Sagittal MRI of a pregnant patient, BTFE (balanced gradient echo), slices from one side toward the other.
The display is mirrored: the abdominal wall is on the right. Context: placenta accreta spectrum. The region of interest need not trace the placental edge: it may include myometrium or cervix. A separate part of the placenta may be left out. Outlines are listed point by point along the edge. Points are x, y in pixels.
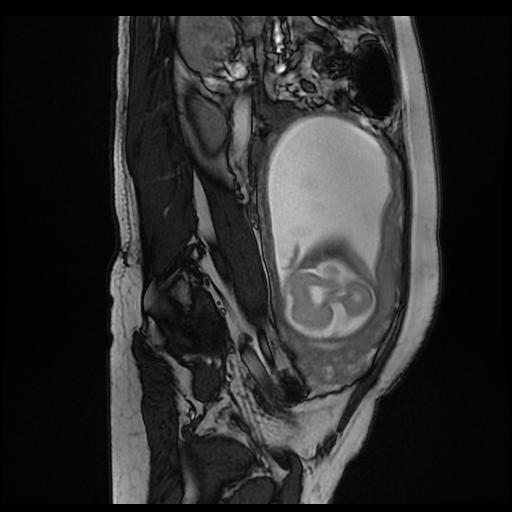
Image 1: placenta accreta region of interest, outline 392,199 384,218 379,308 370,331 344,347 319,350 302,344 285,327 276,323 303,379 315,394 342,388 354,382 368,369 394,313 400,263 400,226.
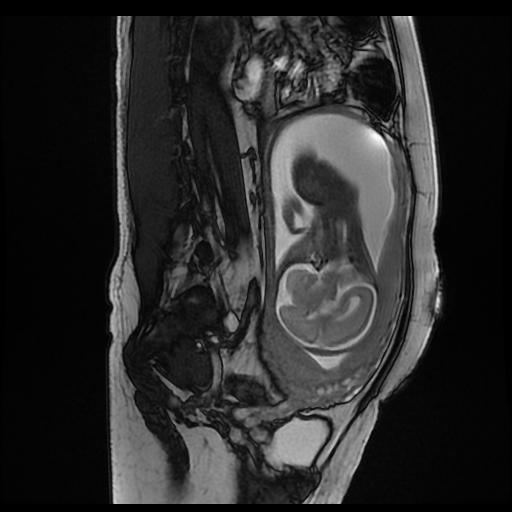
Image 2: region of interest, outline 394,229 381,253 376,315 362,345 338,368 320,369 285,334 266,298 262,322 269,362 279,382 295,398 319,407 343,403 365,386 378,365 395,327 401,292 402,243.
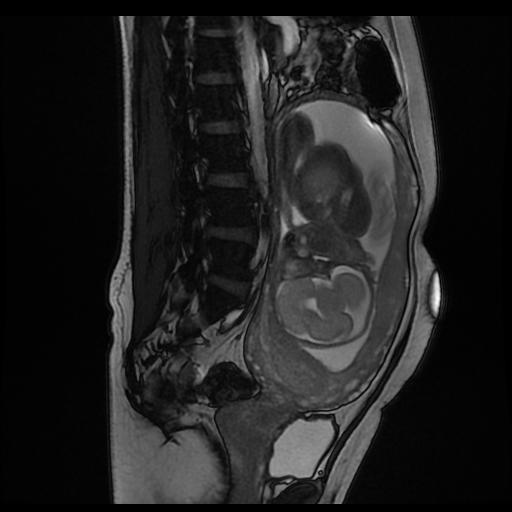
Image 3: region of interest, outline 399,156 398,216 377,286 377,311 369,338 347,370 325,372 281,332 265,282 246,339 259,394 220,413 237,450 270,445 291,418 310,409 333,409 361,396 381,367 408,299 409,229 419,201 415,171.
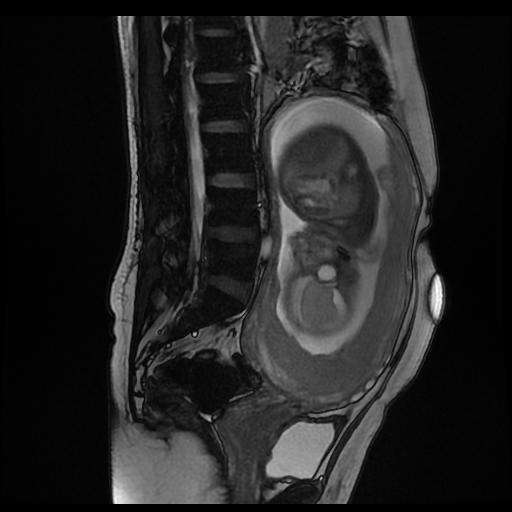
Image 4: region of interest, outline 388,135 392,200 372,304 347,343 320,356 306,354 276,317 278,288 269,263 240,339 267,384 225,416 241,443 260,441 306,411 360,399 391,354 410,295 411,248 423,196 406,154.
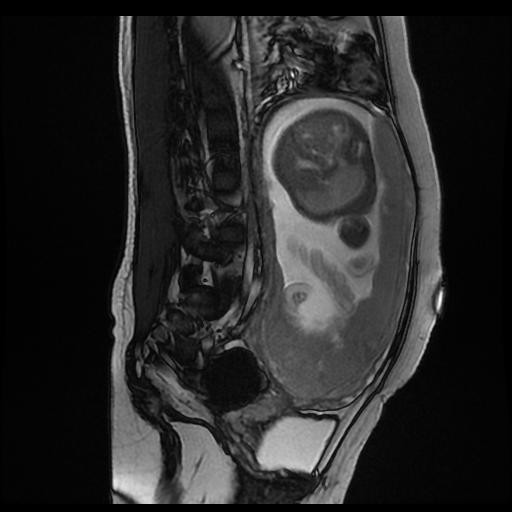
Image 5: region of interest, outline 379,117 376,141 386,182 380,242 383,261 375,272 370,299 358,304 347,327 343,347 332,348 290,326 279,267 266,224 260,220 262,293 252,308 245,338 262,371 298,408 322,411 352,402 375,379 396,330 407,286 416,188 398,142.
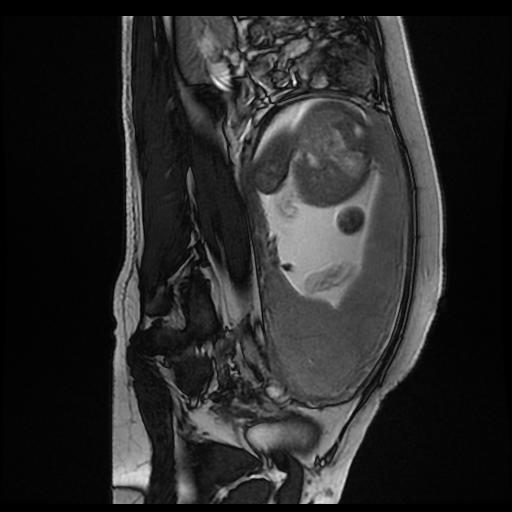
Image 6: region of interest, outline 373,120 377,199 351,290 333,310 306,300 280,271 272,271 262,293 274,366 289,394 314,405 352,398 379,360 401,306 408,192 392,136.
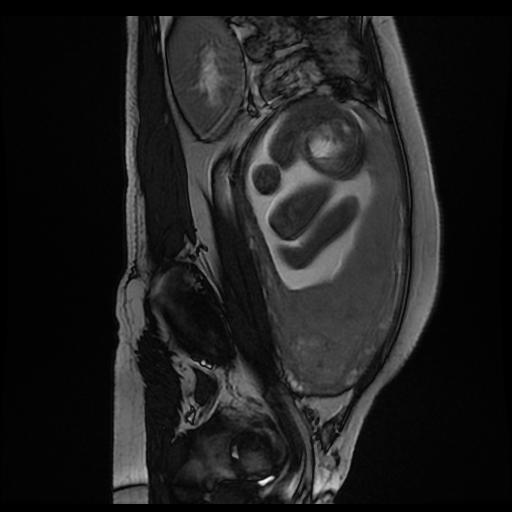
Image 7: region of interest, outline 372,126 376,182 363,230 340,276 295,291 279,281 264,250 252,247 285,372 292,389 304,395 331,395 350,388 368,368 394,315 402,188 395,161 382,135.
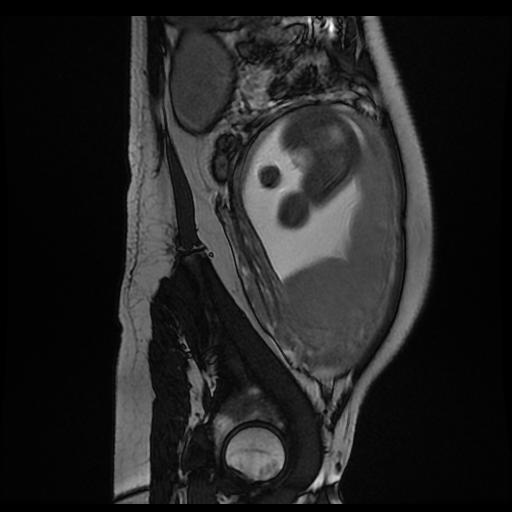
Image 8: region of interest, outline 350,110 366,143 350,260 321,263 286,280 275,278 264,260 287,356 318,380 343,374 356,361 389,301 397,265 391,158 382,133.
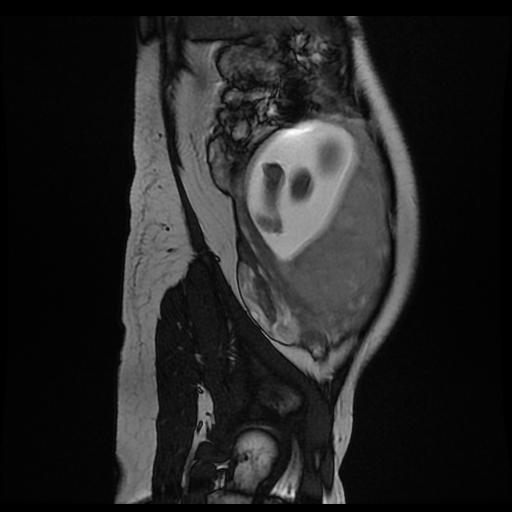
Image 9: region of interest, outline 359,118 347,119 360,135 360,152 336,219 320,242 276,269 293,346 308,353 333,352 361,336 385,289 390,195 383,154.